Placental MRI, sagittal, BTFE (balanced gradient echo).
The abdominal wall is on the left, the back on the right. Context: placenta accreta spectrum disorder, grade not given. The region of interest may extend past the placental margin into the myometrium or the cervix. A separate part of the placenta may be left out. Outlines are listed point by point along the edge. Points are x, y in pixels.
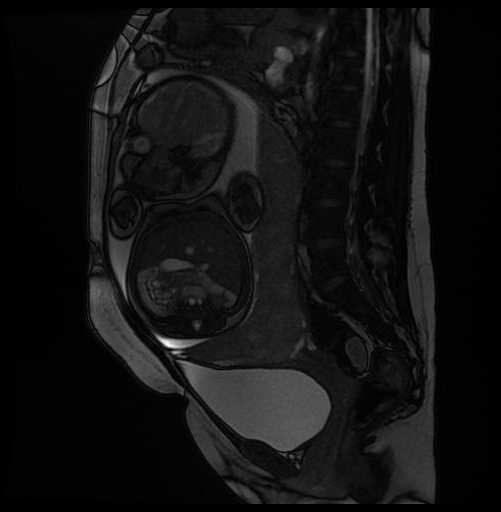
The placental region of interest fills about 6% of the picture.
{"placental region of interest": "outline 261,108 284,130 301,163 296,203 297,290 310,337 359,382 348,403 302,371 268,367 222,370 182,355 184,347 199,345 245,322 253,308 257,283 253,235 268,201 258,166"}